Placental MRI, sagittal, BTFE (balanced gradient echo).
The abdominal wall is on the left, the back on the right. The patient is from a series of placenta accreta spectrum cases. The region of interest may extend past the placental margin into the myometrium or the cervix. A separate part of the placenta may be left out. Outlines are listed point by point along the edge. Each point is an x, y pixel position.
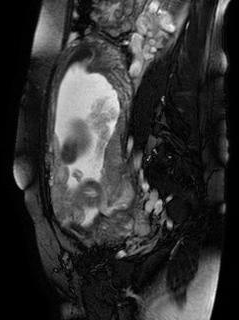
The region of interest for placenta accreta fills about 8% of the picture.
{"region of interest for placenta accreta": "outline 125,106 126,171 135,192 134,201 141,205 148,216 146,225 142,235 133,235 111,243 106,240 82,245 79,238 65,231 55,220 47,186 46,151 54,136 59,161 67,170 64,183 74,191 82,204 79,208 82,215 77,224 82,229 86,228 101,213 102,170 106,148 112,140"}